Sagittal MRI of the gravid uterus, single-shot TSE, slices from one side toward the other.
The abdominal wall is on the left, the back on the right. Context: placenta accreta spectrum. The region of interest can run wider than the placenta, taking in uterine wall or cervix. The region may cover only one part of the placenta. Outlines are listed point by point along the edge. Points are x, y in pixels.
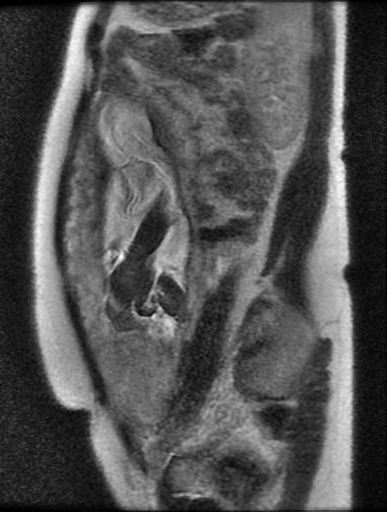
Image 1: placental region of interest, outline 89,223 100,226 100,312 111,336 147,337 164,348 178,340 175,392 162,428 135,425 111,398 96,362 69,260 78,227.
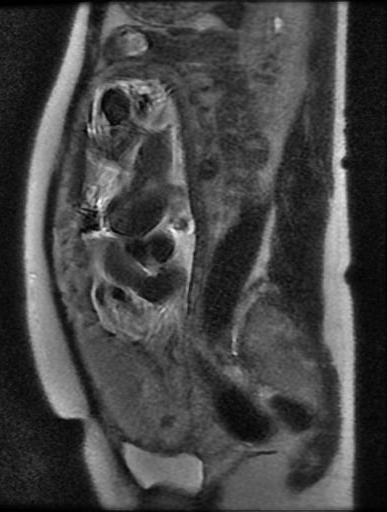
Image 2: region of interest, outline 66,241 85,250 89,308 99,325 144,346 160,370 181,324 212,416 209,442 194,454 144,448 122,437 96,397 54,282 51,252.
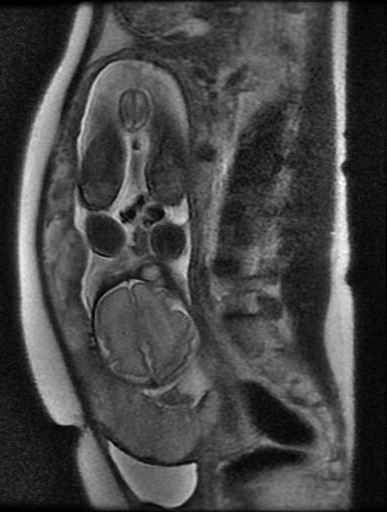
Image 3: region of interest, outline 60,220 82,238 77,298 97,370 159,410 194,409 219,387 238,386 254,432 245,450 226,459 166,465 121,448 106,433 75,381 42,268 45,233.
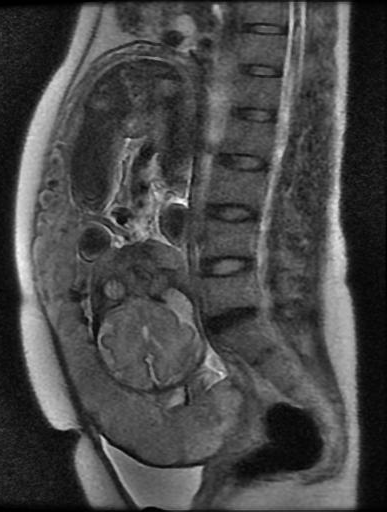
Image 4: region of interest, outline 65,168 75,223 71,295 94,356 119,387 173,411 218,387 236,364 251,387 251,422 235,451 185,464 144,462 122,449 77,396 32,259 37,228 56,201.
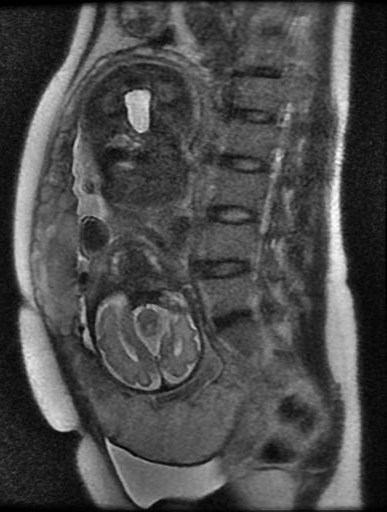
Image 5: region of interest, outline 68,197 76,210 80,336 110,383 157,407 186,401 220,374 222,357 211,333 259,372 270,401 252,449 234,462 218,449 196,463 157,461 113,441 94,417 40,312 32,266 32,249 54,204.
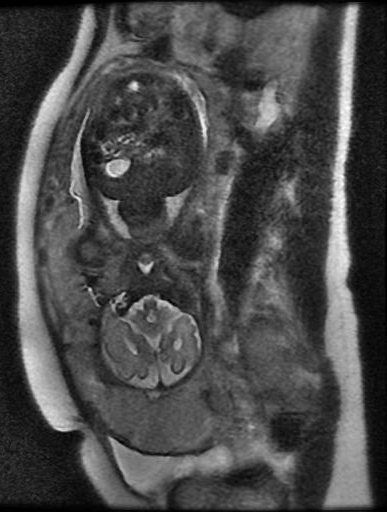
Image 6: region of interest, outline 70,201 76,205 71,250 90,291 91,357 98,376 105,384 166,399 182,394 211,367 235,409 229,432 216,446 191,454 149,452 96,425 69,375 40,278 41,231 51,210.
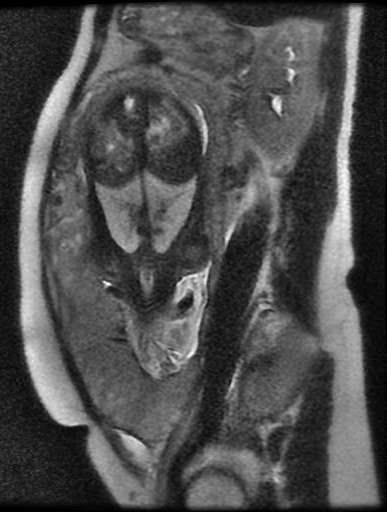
Image 7: region of interest, outline 77,180 87,261 117,310 129,353 152,373 169,376 189,359 201,373 174,434 160,444 106,416 81,378 47,290 47,234.
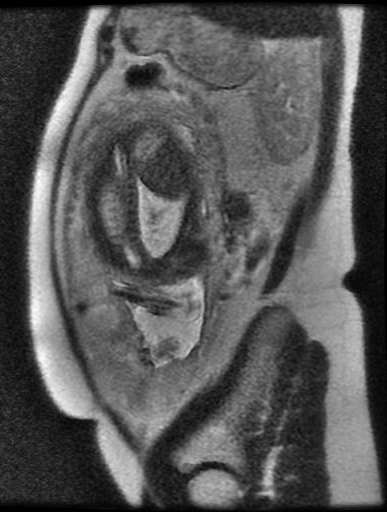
Image 8: region of interest, outline 70,221 84,227 150,364 174,361 202,342 173,408 134,421 112,400 88,358 67,298 64,235.